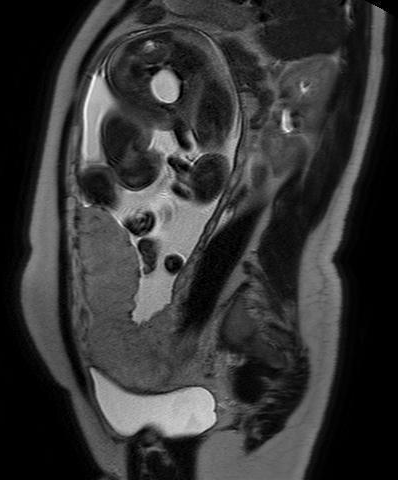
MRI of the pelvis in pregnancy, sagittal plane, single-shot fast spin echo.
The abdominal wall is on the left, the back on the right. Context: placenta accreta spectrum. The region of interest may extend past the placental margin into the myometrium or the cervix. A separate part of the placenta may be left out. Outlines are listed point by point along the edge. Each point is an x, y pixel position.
At its thickest the placenta accreta region of interest measures about 35% of its long extent. It takes up about 7% of the picture's area.
Placenta accreta region of interest: outline 90,206 126,231 135,253 131,322 141,325 175,307 176,359 170,381 156,390 126,388 90,365 76,340 64,226 69,210.